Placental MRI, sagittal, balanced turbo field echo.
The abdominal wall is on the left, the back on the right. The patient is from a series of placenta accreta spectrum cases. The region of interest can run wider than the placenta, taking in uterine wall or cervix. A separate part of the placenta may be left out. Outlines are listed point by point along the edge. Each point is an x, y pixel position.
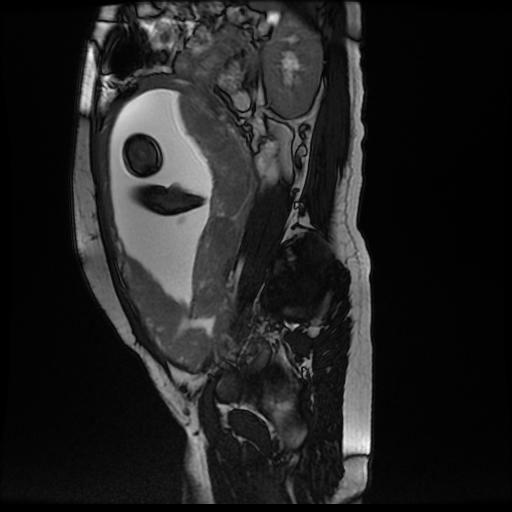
Position of the placental region of interest: outline 192,86 218,95 233,114 252,151 252,172 259,182 228,290 226,341 218,361 196,371 175,362 142,329 114,255 120,251 143,267 160,290 190,314 196,261 214,194 214,170 183,127 180,99.
- The region fills about 6% of the picture.
- It spans about 55% of the picture's height.